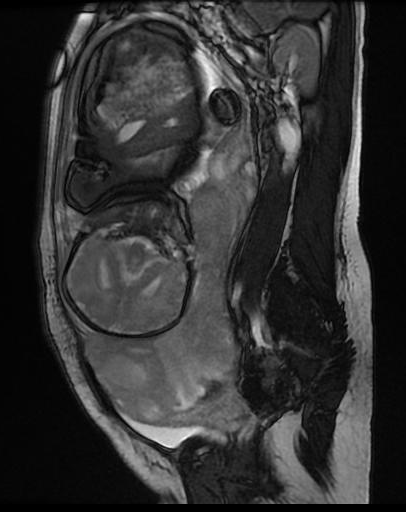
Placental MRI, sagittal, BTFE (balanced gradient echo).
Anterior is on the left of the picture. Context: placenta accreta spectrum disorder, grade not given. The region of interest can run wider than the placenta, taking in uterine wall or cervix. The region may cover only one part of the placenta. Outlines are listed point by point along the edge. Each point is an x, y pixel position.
The region of interest for placenta accreta fills about 10% of the picture. It spans about 60% of the picture's height.
{"region of interest for placenta accreta": "outline (242, 133) (254, 148) (258, 186) (228, 269) (227, 311) (238, 341) (234, 385) (249, 417) (242, 431) (230, 435) (198, 426) (146, 425) (124, 412) (83, 362) (83, 335) (152, 339) (183, 324) (200, 257) (193, 195) (210, 183) (225, 144)"}